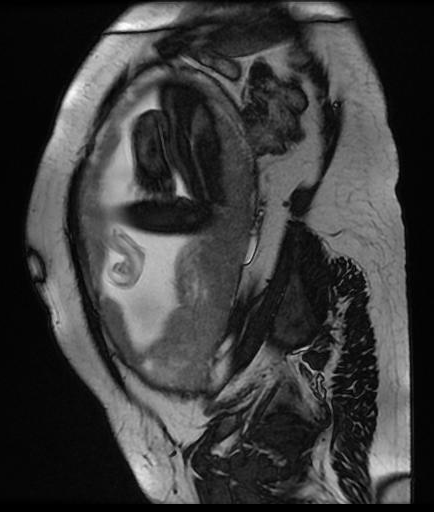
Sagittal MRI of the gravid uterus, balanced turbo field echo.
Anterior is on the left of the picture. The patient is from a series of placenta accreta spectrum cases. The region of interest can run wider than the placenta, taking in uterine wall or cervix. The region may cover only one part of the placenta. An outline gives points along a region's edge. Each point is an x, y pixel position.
- The placental region of interest fills about 8% of the picture.
Position of the placental region of interest: outline (203, 75) (226, 94) (243, 119) (256, 179) (251, 232) (224, 330) (208, 379) (198, 392) (189, 394) (157, 386) (134, 371) (121, 355) (92, 297) (80, 245) (77, 201) (97, 134) (103, 124) (111, 124) (117, 139) (96, 188) (105, 238) (100, 289) (119, 312) (130, 351) (147, 351) (160, 341) (181, 304) (177, 263) (183, 250) (211, 234) (228, 204) (220, 136).